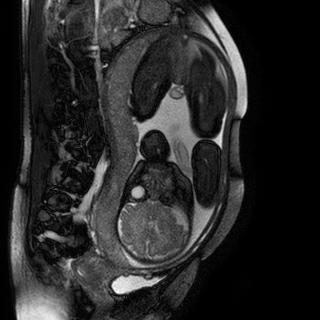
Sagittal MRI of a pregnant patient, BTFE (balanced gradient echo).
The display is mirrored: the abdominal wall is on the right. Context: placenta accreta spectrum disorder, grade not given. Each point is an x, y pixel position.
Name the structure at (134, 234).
Fetal brain.
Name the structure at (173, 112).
Amniotic fluid.
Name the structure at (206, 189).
Fetal limb.
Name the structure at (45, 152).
Paraspinal muscle.
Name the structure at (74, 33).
Maternal bowel.